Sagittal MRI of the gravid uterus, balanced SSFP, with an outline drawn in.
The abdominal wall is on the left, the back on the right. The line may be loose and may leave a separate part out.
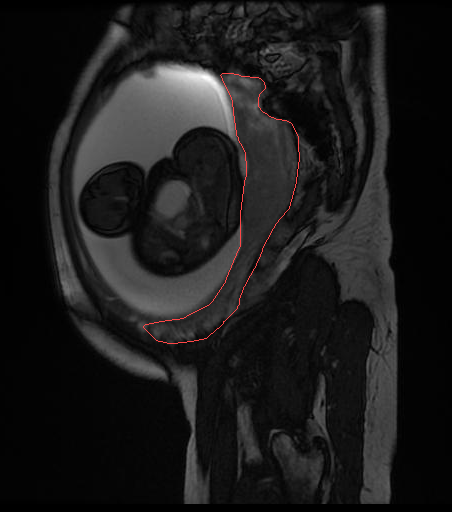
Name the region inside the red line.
The placental region of interest. It takes up about 4% of the picture's area. From top to bottom the region covers roughly 50% of the picture.